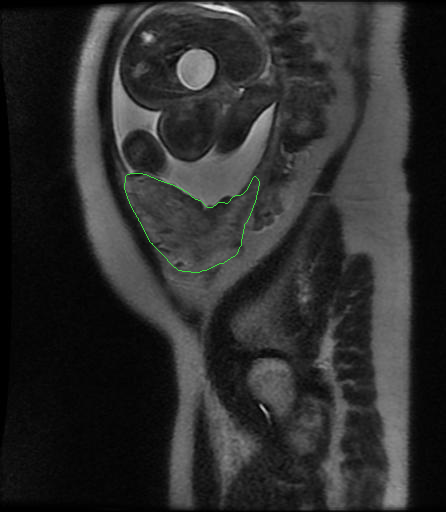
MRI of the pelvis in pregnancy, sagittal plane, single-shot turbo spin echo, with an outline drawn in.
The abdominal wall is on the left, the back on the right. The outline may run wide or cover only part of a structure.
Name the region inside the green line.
The placental region of interest. It takes up about 3% of the picture's area.